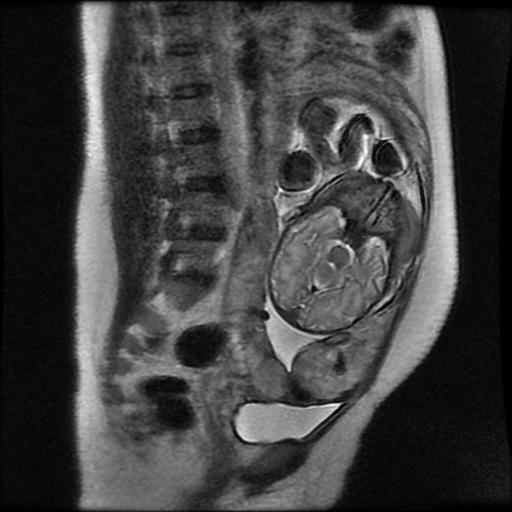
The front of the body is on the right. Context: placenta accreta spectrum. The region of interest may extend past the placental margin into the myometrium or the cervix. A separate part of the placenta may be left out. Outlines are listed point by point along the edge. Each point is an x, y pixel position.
Sagittal MRI of a pregnant patient.
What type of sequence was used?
Single-shot fast spin echo.
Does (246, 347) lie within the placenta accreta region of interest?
Yes.
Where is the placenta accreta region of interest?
Placenta accreta region of interest: outline 268,197 249,198 234,239 224,280 225,347 209,396 272,397 297,404 340,397 361,384 379,352 395,306 306,348 292,370 285,371 271,350 261,319 264,258 275,227.